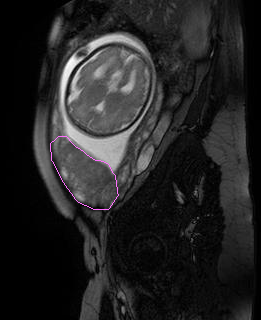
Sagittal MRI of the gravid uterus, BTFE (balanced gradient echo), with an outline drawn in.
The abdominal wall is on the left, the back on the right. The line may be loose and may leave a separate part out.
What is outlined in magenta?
The placental region of interest. It spans about 20% of the picture's height. It takes up about 3% of the picture's area.